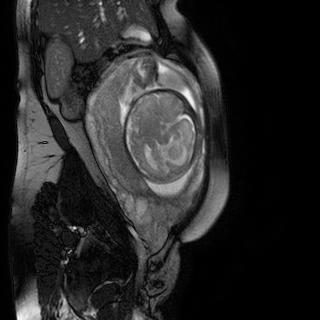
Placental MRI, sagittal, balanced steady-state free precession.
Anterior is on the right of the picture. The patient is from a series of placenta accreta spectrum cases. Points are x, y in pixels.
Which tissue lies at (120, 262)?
Femoral head.
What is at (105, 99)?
Placenta.
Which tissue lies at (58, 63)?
Maternal kidney.